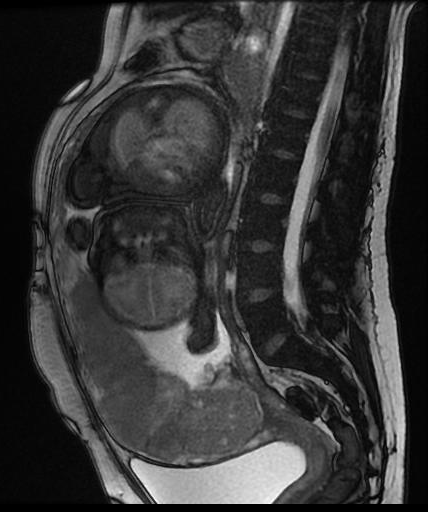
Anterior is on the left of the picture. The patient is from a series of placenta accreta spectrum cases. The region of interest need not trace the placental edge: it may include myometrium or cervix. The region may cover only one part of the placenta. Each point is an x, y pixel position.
MRI of the pelvis in pregnancy, sagittal plane.
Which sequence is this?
Balanced steady-state free precession.
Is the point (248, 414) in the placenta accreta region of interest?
Yes, it is inside.
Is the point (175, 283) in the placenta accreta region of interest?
No, it lies outside the region.
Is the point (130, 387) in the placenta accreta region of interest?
Yes, it lies within the region.